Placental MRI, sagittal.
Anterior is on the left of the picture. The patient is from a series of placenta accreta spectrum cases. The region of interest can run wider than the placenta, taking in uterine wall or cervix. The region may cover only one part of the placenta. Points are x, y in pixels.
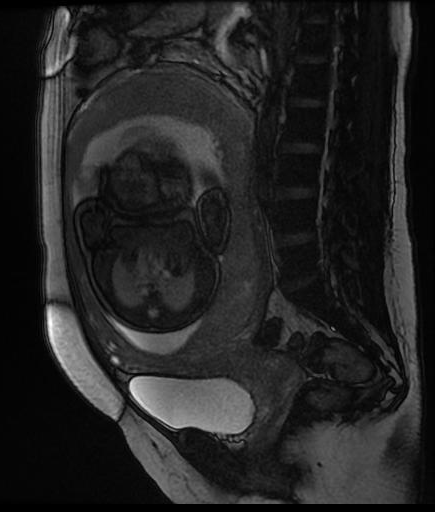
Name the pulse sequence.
BTFE (balanced gradient echo).
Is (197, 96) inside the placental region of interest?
Yes.
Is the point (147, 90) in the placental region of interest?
Yes, it is inside.
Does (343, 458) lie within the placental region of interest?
No, it lies outside the region.